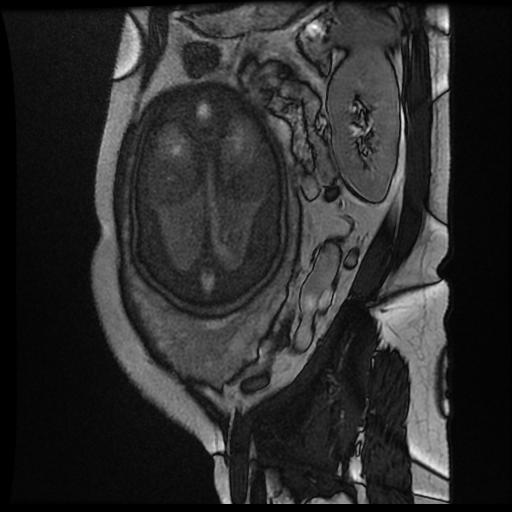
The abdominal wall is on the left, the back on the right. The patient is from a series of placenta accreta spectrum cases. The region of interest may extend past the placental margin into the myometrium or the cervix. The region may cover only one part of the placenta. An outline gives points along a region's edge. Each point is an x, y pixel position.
Sagittal MRI of the gravid uterus, balanced turbo field echo, slices from one side toward the other.
Image 1: placental region of interest, outline 261,304 268,307 260,349 253,363 228,385 215,387 179,377 165,360 160,347 177,324 211,327.
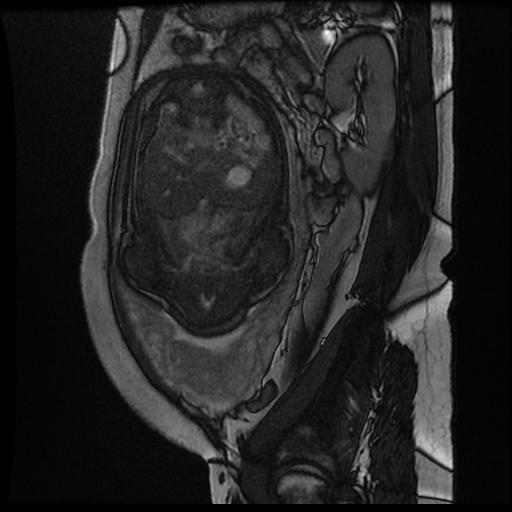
Image 2: region of interest, outline 257,319 267,337 263,384 241,404 209,413 181,398 160,377 144,342 143,330 157,330 207,349 226,349.
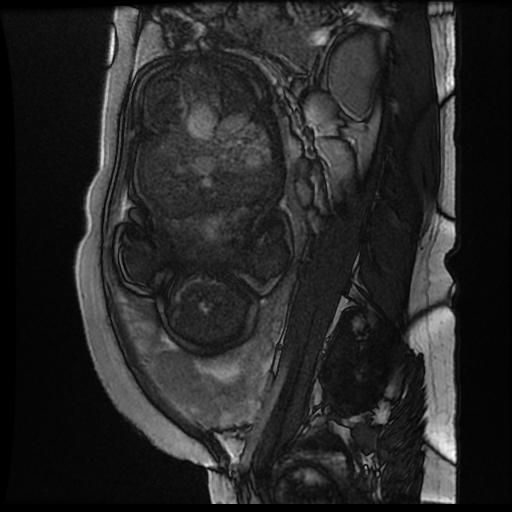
Image 3: region of interest, outline 295,276 274,343 262,404 247,420 228,427 203,426 184,416 151,380 125,332 114,294 122,291 151,303 160,343 201,374 227,380 259,327 277,284.
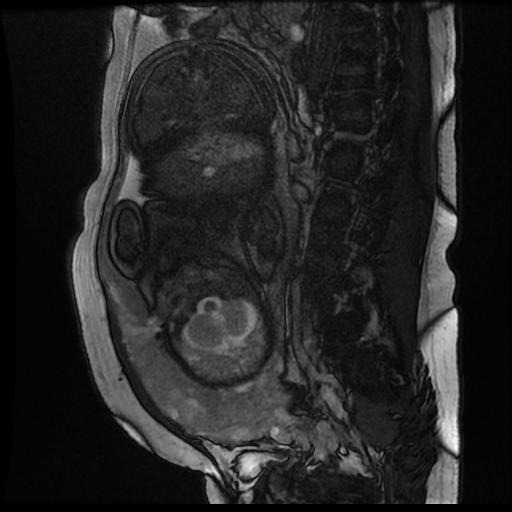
Image 4: region of interest, outline 102,262 124,277 153,315 171,359 196,380 216,390 243,390 279,358 275,387 282,411 268,431 249,442 224,444 179,426 158,409 129,361.
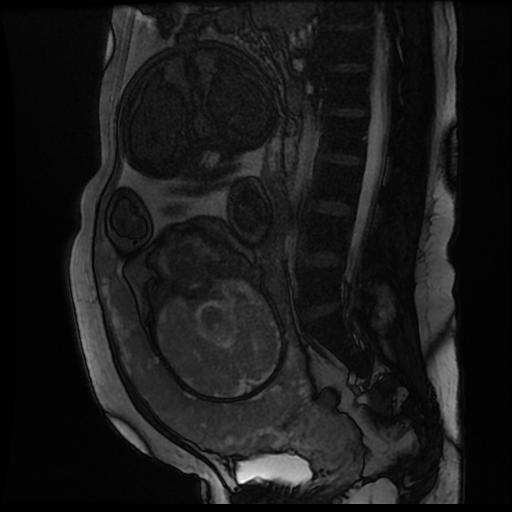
Image 5: region of interest, outline 100,243 110,248 150,348 182,388 203,402 259,401 283,371 288,352 286,329 262,261 266,248 280,243 286,290 312,393 319,403 349,422 348,442 336,460 322,469 290,452 260,457 226,454 204,449 180,435 157,412 121,360 96,280.
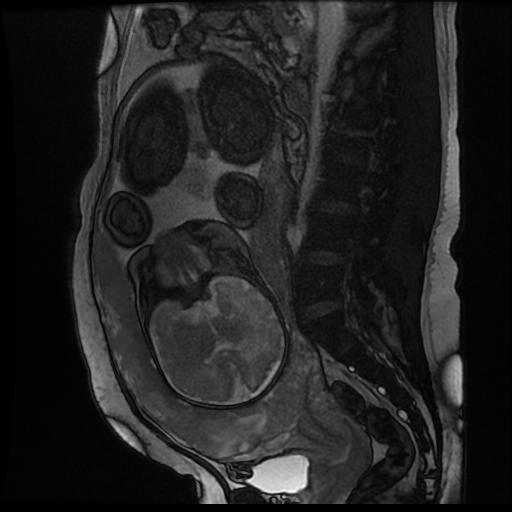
Image 6: region of interest, outline 279,128 293,190 283,236 295,315 358,437 350,449 335,458 274,455 234,462 182,444 163,431 135,398 117,361 93,279 94,242 103,234 116,250 144,352 175,400 193,409 234,409 273,395 287,366 291,323 258,263 252,230 262,209 267,163.
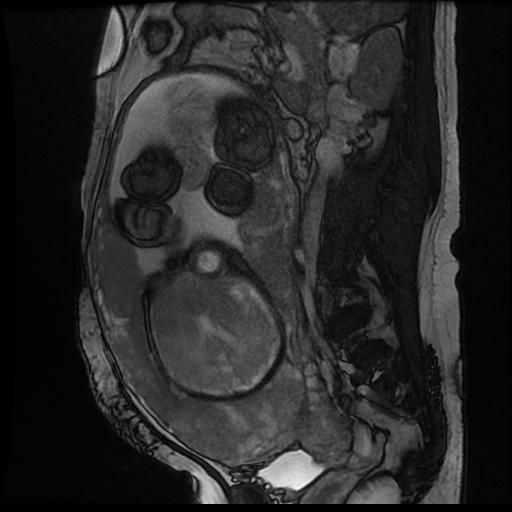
Image 7: region of interest, outline 286,145 296,192 292,268 305,327 328,392 348,416 352,443 345,458 326,464 304,448 287,446 233,466 179,440 121,374 96,278 96,224 108,197 116,227 136,258 144,334 165,379 205,401 247,398 276,378 287,332 281,299 240,237 241,220.
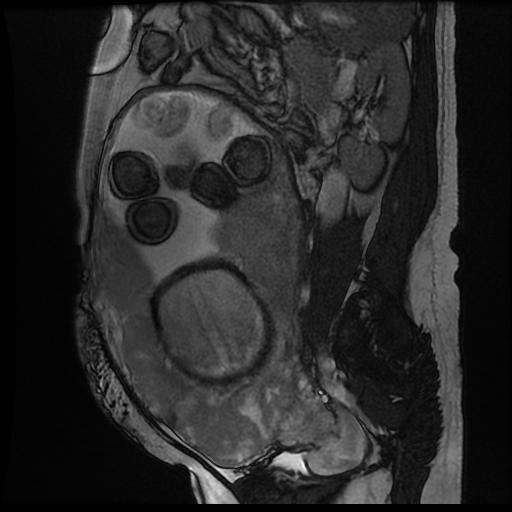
Image 8: region of interest, outline 283,146 303,226 299,349 336,438 314,449 273,445 254,461 225,467 155,418 125,376 94,301 93,222 99,202 147,268 153,332 169,367 196,383 245,381 275,351 275,315 242,266 213,240 221,216 269,175.
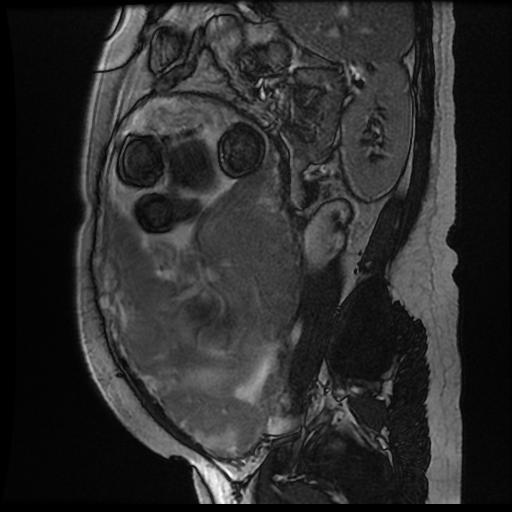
Image 9: region of interest, outline 278,147 304,267 288,338 289,381 256,450 225,460 167,424 119,356 99,310 100,221 107,200 132,220 151,263 175,282 183,327 194,340 223,347 239,314 192,245 191,228.
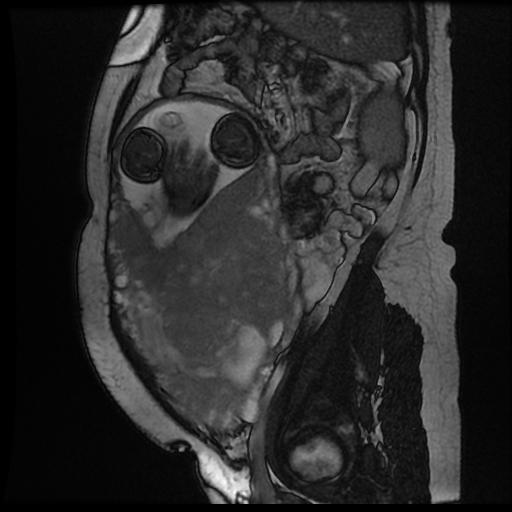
Image 10: region of interest, outline 265,156 274,160 283,221 299,265 299,322 254,412 225,428 199,425 176,409 137,362 120,324 110,257 113,169 143,229 161,248 187,232 225,187.
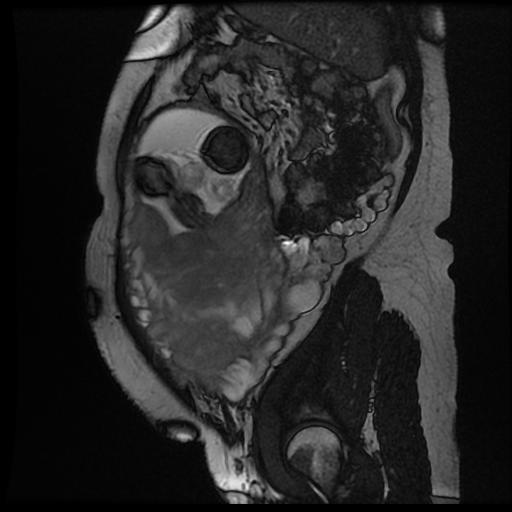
Image 11: region of interest, outline 260,173 283,296 267,328 229,363 220,381 202,382 150,336 135,292 130,228 142,206 176,234 197,232 239,201 249,178.